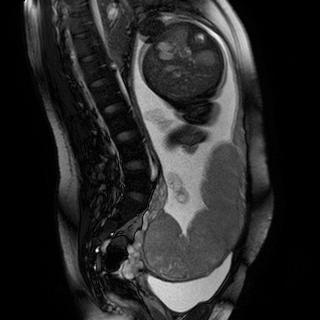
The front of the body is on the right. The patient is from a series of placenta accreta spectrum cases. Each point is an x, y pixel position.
Sagittal MRI of the gravid uterus, balanced steady-state free precession.
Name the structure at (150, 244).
Placenta.
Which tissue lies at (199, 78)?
Fetal trunk.
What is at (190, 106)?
Fetal limb.
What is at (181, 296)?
Maternal bladder.
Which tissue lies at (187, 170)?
Amniotic fluid.